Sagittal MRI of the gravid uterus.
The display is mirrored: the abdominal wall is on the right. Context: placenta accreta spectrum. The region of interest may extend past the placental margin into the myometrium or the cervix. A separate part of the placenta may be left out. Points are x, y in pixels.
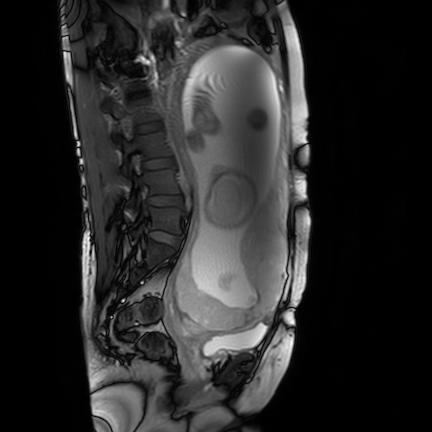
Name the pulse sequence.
Balanced turbo field echo.
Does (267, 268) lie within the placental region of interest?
Yes.
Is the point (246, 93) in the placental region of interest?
No.
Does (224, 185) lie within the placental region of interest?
No.